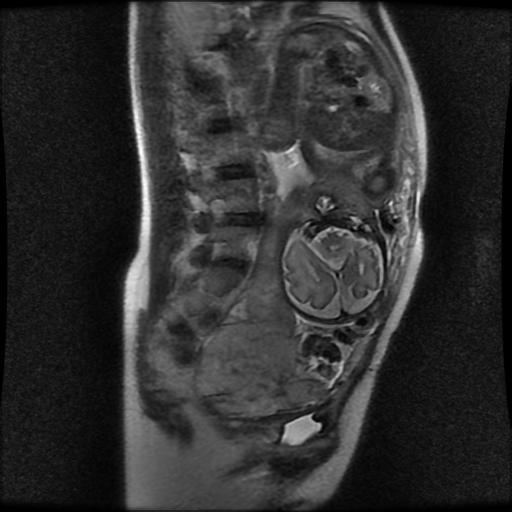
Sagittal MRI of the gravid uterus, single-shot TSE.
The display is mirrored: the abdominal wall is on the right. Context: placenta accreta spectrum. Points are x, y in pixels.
Position of the amniotic fluid: (289, 163).
Position of the fetal brain: (297, 257).
Position of the placenta: (270, 341).
Position of the maternal bladder: (295, 433).
Position of the subcutaneous fat: (192, 472).